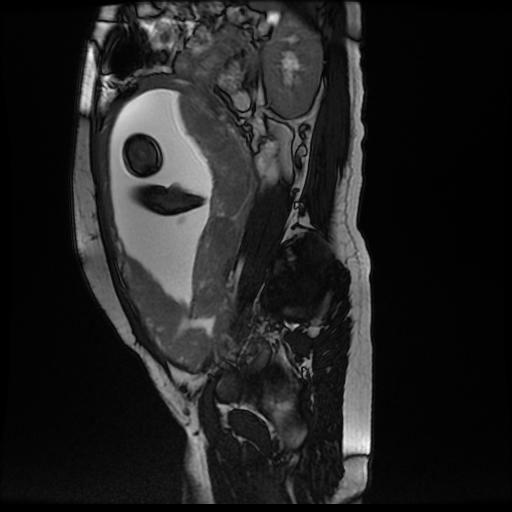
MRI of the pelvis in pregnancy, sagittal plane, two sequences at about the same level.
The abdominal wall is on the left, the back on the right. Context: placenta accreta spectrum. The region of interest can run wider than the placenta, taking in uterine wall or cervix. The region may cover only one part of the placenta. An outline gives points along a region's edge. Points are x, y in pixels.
Image 1, balanced steady-state free precession: region of interest for placenta accreta, outline 192,86 218,95 233,114 252,151 252,172 259,182 228,290 226,341 218,361 196,371 175,362 142,329 114,255 120,251 143,267 160,290 190,314 196,261 214,194 214,170 183,127 180,99.
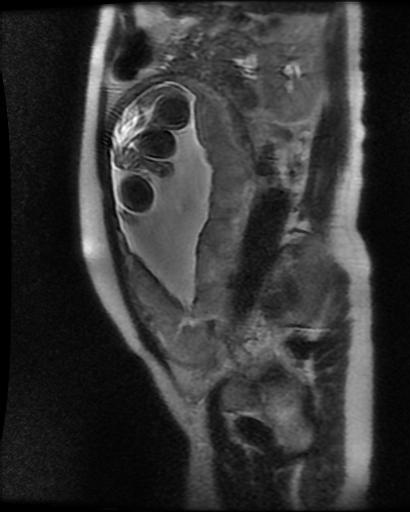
Image 2, single-shot TSE: region of interest, outline 207,83 232,103 254,170 233,265 227,345 209,363 187,364 164,353 135,319 119,287 119,260 129,257 172,301 196,307 200,243 211,223 217,169 197,130 198,93.